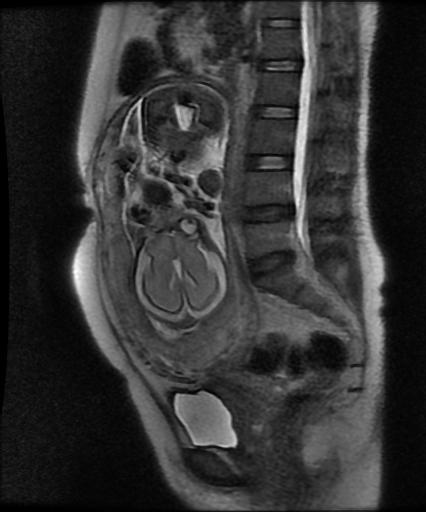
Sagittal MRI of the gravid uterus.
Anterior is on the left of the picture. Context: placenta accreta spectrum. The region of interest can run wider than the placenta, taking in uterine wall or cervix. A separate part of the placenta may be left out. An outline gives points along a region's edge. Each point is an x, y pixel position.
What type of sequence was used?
Single-shot turbo spin echo.
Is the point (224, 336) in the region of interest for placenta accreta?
Yes, it is inside.
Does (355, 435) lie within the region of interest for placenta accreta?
No.
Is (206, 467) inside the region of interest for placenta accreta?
No, it is outside.
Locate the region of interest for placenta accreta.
Region of interest for placenta accreta: outline 116,120 116,214 128,248 129,281 144,319 163,340 186,340 190,330 222,305 232,272 228,216 247,272 254,323 240,366 253,376 279,381 286,390 268,418 252,420 198,381 170,379 150,367 125,329 102,255 104,222 93,166 102,138.